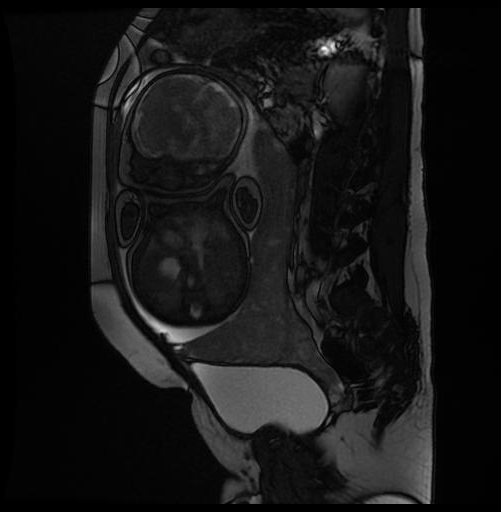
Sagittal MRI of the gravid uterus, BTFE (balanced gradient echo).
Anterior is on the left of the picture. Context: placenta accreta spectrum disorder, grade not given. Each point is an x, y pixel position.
{"maternal vertebral body": "(351, 157)", "placenta": "(279, 207)", "cervix": "(303, 351)", "maternal bladder": "(245, 401)"}